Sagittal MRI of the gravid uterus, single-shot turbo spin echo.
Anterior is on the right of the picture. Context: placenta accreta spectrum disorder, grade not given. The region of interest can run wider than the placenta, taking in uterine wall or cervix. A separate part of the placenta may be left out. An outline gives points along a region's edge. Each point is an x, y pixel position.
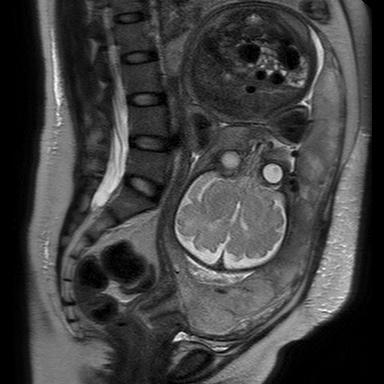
Measurements: The placental region of interest spans about 75% of the picture's height.
Placental region of interest: outline (329, 49) (314, 93) (311, 133) (297, 164) (298, 189) (292, 236) (282, 256) (231, 287) (207, 288) (189, 280) (179, 254) (160, 225) (156, 232) (160, 248) (158, 285) (130, 305) (130, 314) (140, 328) (154, 333) (181, 326) (205, 338) (236, 339) (264, 323) (288, 303) (301, 283) (342, 140) (343, 76).